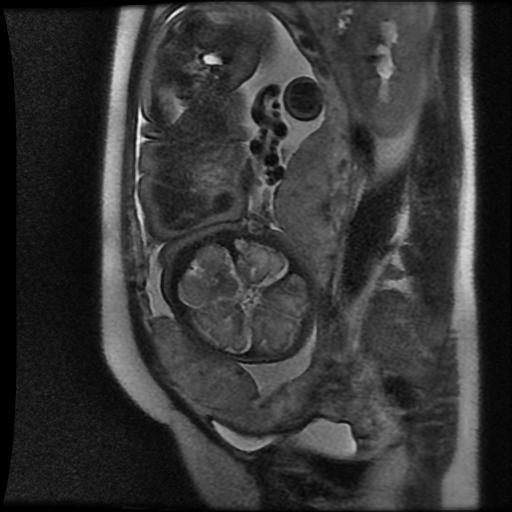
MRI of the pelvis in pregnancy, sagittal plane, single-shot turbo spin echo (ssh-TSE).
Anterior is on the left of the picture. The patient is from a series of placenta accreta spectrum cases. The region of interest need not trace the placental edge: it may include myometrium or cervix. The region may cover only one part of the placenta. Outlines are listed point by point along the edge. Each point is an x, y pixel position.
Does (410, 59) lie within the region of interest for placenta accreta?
No.
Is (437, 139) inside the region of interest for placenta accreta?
No, it is outside.
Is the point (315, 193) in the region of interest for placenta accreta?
Yes.
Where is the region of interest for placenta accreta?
Region of interest for placenta accreta: outline 334,116 343,117 353,165 333,330 314,408 305,427 294,431 245,433 203,417 181,397 158,360 152,322 164,317 205,354 236,364 259,401 300,376 311,360 317,299 295,244 277,224 275,197 296,151.